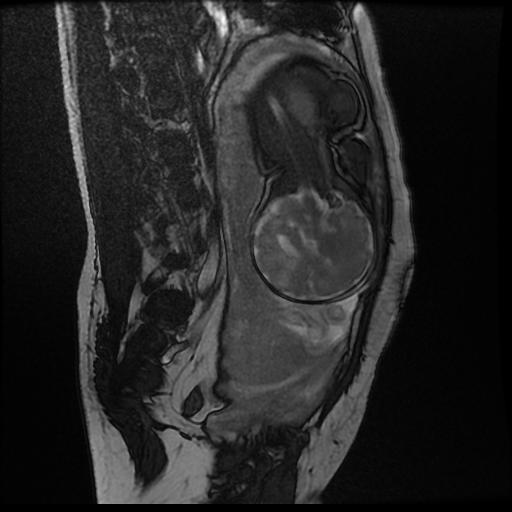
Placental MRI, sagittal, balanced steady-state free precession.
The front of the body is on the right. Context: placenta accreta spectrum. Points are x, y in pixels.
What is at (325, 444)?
Subcutaneous fat.
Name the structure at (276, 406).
Placenta.
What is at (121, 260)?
Paraspinal muscle.
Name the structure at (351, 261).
Fetal brain.